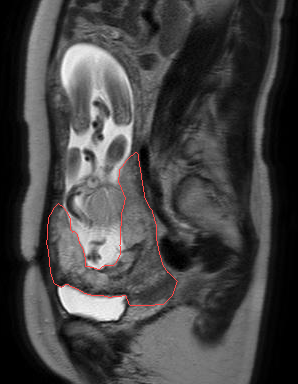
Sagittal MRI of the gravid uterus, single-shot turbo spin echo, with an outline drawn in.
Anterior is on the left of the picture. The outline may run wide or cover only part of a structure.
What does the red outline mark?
The placental region of interest. It fills about 7% of the picture.